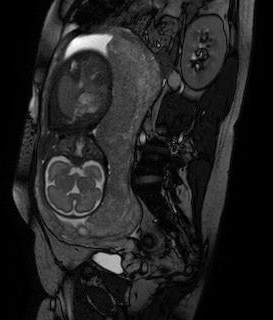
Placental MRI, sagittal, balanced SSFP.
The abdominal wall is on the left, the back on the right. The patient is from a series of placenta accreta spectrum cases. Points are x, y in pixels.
Maternal bowel: (170, 29).
Maternal kidney: (200, 77).
Placenta: (145, 78) and (127, 216).
Iliopsoas muscle: (171, 103).
Fetal trunk: (67, 104).
Fetal brain: (61, 193).
Pubic bone: (78, 274).